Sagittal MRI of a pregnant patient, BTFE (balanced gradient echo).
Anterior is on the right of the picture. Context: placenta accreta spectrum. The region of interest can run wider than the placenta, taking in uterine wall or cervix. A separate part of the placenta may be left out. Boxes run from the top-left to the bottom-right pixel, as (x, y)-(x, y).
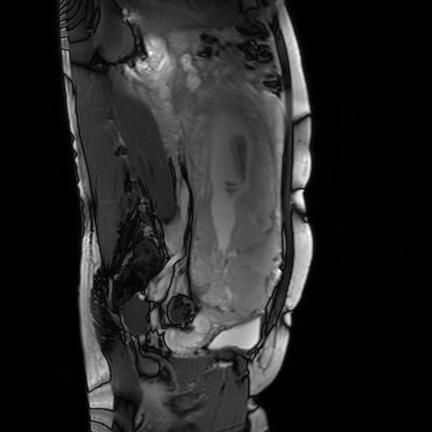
Measurements: From top to bottom the placental region of interest covers roughly 45% of the picture.
Placental region of interest: box (189, 157)-(281, 344).